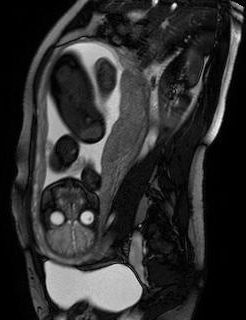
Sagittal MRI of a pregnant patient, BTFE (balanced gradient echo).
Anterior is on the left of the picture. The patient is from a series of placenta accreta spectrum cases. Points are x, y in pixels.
Position of the paraspinal muscle: (217, 51) and (207, 102).
Position of the placenta: (140, 83).
Position of the amniotic fluid: (54, 127).
Position of the iliopsoas muscle: (173, 162) and (136, 185).
Position of the myometrium: (105, 211).
Position of the maternal bladder: (65, 286) and (115, 287).